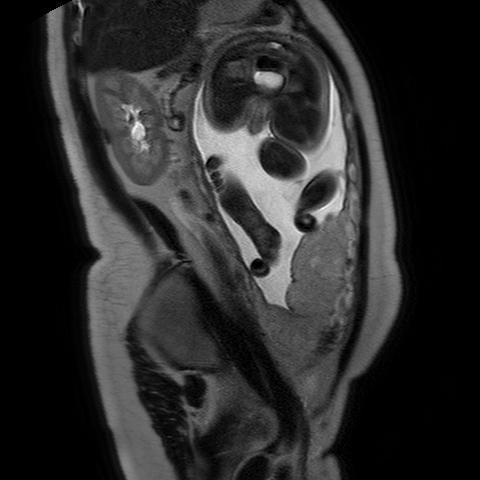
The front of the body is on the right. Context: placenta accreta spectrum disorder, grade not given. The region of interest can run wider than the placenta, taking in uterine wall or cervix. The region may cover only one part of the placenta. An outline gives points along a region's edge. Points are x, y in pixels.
MRI of the pelvis in pregnancy, sagittal plane, single-shot turbo spin echo.
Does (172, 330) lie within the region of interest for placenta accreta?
No, it lies outside the region.
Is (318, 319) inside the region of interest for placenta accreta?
Yes, it is inside.
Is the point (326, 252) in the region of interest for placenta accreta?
Yes.
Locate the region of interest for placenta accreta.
Region of interest for placenta accreta: outline 343,212 303,241 294,265 295,283 287,299 292,311 267,303 249,278 254,311 269,349 280,365 292,372 304,371 327,357 339,342 351,312 357,245 352,225.